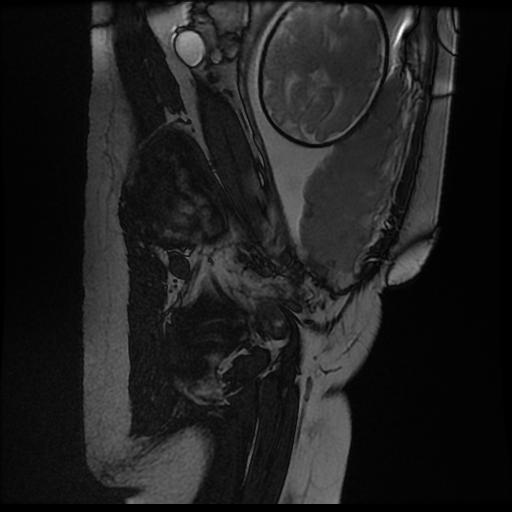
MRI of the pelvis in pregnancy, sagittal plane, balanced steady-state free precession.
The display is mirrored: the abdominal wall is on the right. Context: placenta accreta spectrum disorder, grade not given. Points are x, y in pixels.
Fetal brain: (323, 117).
Subcutaneous fat: (117, 117), (350, 332) and (316, 410).
Placenta: (320, 234).
Hip or thigh muscle: (278, 382) and (234, 431).